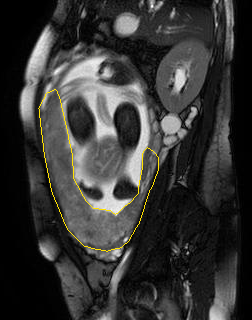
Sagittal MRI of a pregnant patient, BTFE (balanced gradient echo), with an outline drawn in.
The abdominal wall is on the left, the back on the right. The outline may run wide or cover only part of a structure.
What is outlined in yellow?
The region of interest for placenta accreta. It spans about 50% of the picture's height. It takes up about 7% of the picture's area.